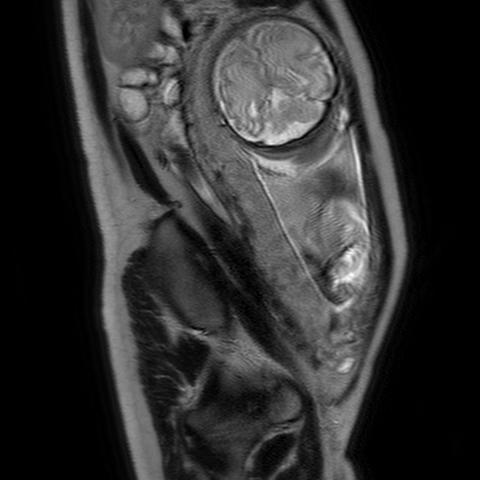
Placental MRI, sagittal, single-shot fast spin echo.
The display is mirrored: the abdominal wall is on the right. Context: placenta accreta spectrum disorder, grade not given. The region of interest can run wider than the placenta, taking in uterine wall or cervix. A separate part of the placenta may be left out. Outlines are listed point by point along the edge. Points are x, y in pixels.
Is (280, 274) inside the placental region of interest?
Yes, it is inside.
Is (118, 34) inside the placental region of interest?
No.
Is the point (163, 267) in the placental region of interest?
No, it is outside.
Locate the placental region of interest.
Placental region of interest: outline 232,15 194,44 182,80 185,125 197,160 235,222 269,307 319,367 345,370 361,346 362,331 351,319 335,316 315,291 252,174 205,98 202,63 213,39.